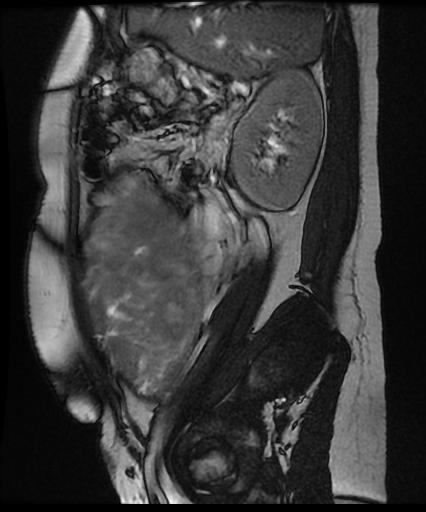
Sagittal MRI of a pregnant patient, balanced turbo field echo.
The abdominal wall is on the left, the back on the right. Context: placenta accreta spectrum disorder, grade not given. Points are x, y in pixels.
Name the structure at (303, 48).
Maternal liver.
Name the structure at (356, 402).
Subcutaneous fat.
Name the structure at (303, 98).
Maternal kidney.
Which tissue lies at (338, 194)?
Paraspinal muscle.
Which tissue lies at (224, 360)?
Iliopsoas muscle.